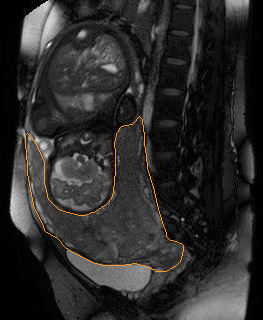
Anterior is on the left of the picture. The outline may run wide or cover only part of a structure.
MRI of the pelvis in pregnancy, sagittal plane, balanced turbo field echo, with an outline drawn in.
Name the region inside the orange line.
The placental region of interest. It takes up about 11% of the picture's area.